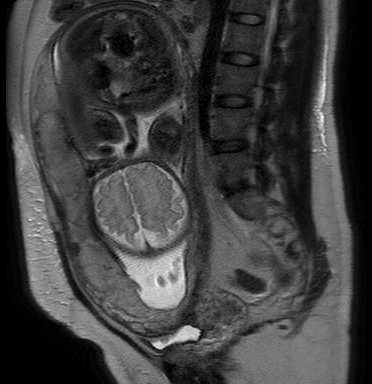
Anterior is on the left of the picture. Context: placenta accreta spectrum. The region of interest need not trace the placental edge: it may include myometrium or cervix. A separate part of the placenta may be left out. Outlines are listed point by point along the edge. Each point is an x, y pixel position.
Placental MRI, sagittal, single-shot TSE.
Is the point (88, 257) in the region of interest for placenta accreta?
Yes, it lies within the region.
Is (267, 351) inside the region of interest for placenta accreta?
No, it lies outside the region.
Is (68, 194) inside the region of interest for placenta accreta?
Yes.
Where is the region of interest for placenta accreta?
Region of interest for placenta accreta: outline 53,41 52,79 64,128 83,167 87,226 148,307 164,311 179,308 188,291 186,255 192,238 200,233 202,259 195,294 186,316 171,331 159,336 146,336 120,324 91,299 73,271 66,240 32,140 30,88 33,70 41,52.